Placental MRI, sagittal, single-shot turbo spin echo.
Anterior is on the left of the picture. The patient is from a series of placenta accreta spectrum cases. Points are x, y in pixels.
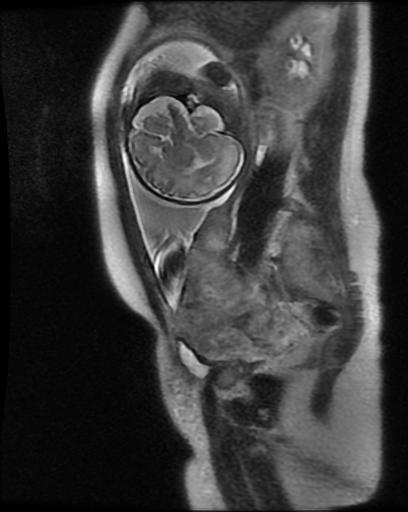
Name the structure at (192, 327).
Placenta.
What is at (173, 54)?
Amniotic fluid.
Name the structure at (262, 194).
Iliopsoas muscle.
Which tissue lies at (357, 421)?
Subcutaneous fat.